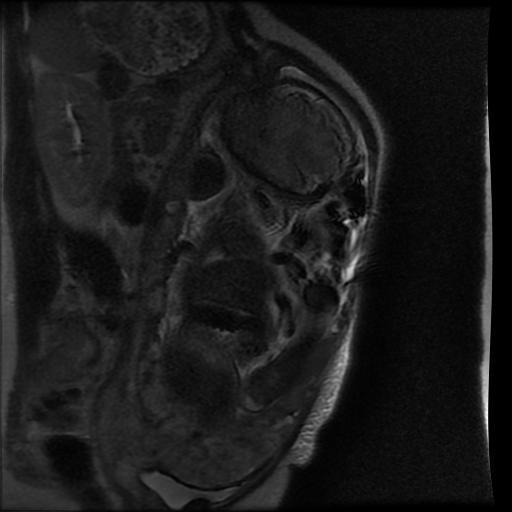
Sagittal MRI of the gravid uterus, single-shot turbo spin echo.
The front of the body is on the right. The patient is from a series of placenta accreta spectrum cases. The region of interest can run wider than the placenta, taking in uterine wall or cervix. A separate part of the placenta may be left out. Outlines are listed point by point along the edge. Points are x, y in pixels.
Region of interest for placenta accreta: outline (331, 338) (317, 349) (299, 392) (250, 416) (202, 417) (173, 406) (166, 394) (152, 393) (144, 379) (102, 405) (109, 451) (120, 468) (147, 465) (202, 489) (244, 482) (325, 379).
The region fills about 5% of the picture. It spans about 30% of the picture's height.